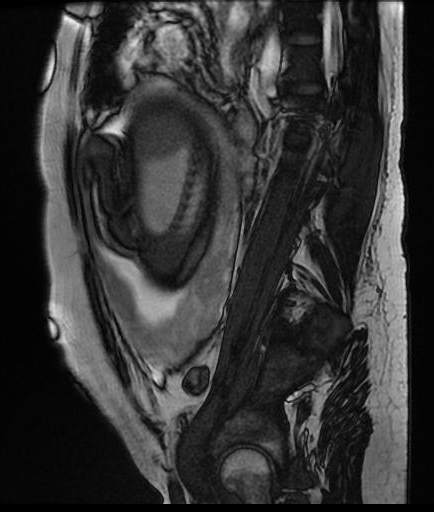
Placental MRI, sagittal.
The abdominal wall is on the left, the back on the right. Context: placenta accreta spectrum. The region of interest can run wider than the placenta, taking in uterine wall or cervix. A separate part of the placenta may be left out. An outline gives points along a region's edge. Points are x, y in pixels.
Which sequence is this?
Balanced SSFP.
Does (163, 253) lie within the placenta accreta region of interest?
No, it is outside.
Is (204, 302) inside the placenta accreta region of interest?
Yes.
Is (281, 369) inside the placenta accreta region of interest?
No, it lies outside the region.
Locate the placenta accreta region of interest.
Placenta accreta region of interest: outline 220,118 237,146 241,188 240,233 228,297 206,341 187,364 166,374 149,369 129,349 107,303 94,250 112,277 128,284 132,310 146,326 151,330 167,327 200,273 214,239 223,183.